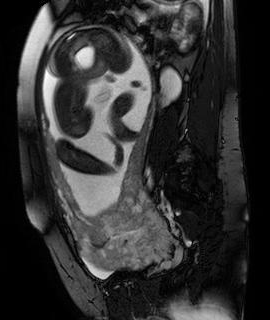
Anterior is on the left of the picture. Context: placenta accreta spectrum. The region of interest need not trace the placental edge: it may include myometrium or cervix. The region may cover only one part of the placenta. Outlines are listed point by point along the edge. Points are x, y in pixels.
Sagittal MRI of the gravid uterus, balanced turbo field echo.
Region of interest for placenta accreta: outline 149,111 141,185 146,199 160,215 167,230 171,255 137,268 101,268 88,261 65,220 47,155 47,135 79,210 84,217 97,216 119,202 130,159.
- The region takes up about 9% of the picture's area.
- From top to bottom the region covers roughly 50% of the picture.